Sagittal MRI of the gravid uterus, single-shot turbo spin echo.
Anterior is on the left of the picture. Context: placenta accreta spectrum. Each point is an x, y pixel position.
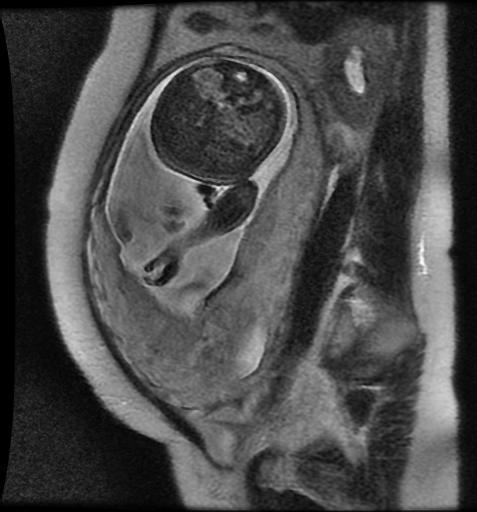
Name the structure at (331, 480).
Femoral head.
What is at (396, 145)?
Paraspinal muscle.
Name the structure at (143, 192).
Amniotic fluid.
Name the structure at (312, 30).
Maternal bowel.
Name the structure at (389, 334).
Hip bone.